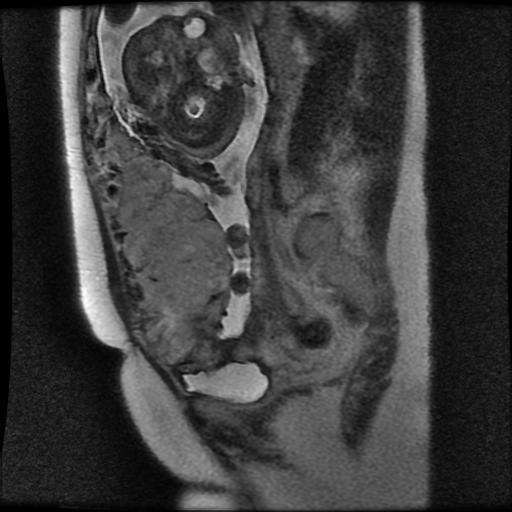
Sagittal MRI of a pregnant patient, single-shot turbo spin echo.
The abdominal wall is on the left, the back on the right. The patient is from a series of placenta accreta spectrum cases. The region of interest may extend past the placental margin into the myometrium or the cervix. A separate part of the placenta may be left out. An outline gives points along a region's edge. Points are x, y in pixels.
The placenta accreta region of interest fills about 10% of the picture. It spans about 55% of the picture's height.
Placenta accreta region of interest: outline (102, 104) (129, 139) (164, 166) (171, 187) (200, 200) (221, 232) (229, 263) (218, 337) (241, 334) (255, 298) (248, 190) (250, 163) (264, 131) (261, 219) (282, 302) (279, 342) (266, 355) (188, 375) (165, 364) (139, 336) (89, 158) (92, 121).